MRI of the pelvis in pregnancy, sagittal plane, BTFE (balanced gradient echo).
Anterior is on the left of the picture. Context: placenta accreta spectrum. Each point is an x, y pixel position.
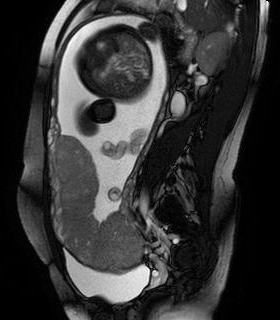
{"amniotic fluid": "(74, 93), (144, 118) and (113, 173)", "iliopsoas muscle": "(155, 170)", "placenta": "(74, 182) and (75, 216)", "maternal bladder": "(121, 288)"}